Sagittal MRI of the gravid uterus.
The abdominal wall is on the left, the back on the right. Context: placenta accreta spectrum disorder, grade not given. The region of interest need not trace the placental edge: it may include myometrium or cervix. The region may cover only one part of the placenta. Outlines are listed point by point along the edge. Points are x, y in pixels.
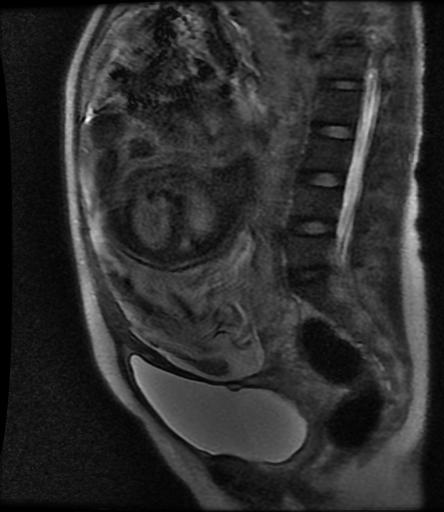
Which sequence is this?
Single-shot turbo spin echo (ssh-TSE).
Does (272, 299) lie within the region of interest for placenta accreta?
Yes, it is inside.
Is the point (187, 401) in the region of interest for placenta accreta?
No, it lies outside the region.
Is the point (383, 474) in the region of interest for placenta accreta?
No.
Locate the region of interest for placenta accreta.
Region of interest for placenta accreta: outline 256,20 288,45 309,116 275,245 282,281 297,302 294,345 301,363 312,374 297,401 267,387 268,354 254,298 254,213 276,114 254,47 250,21.